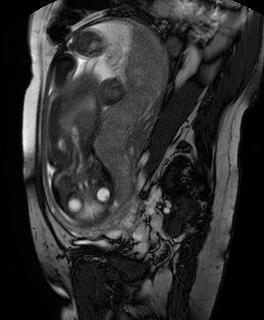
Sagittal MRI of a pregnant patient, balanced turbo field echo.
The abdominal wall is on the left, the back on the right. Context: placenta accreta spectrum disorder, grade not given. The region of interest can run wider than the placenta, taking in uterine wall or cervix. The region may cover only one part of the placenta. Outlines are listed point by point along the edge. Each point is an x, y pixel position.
Measurements: At its thickest the placenta accreta region of interest measures about 25% of its long extent.
Placenta accreta region of interest: outline 132,17 159,36 168,59 167,80 159,114 133,165 134,192 129,205 121,210 116,178 95,144 104,112 130,91.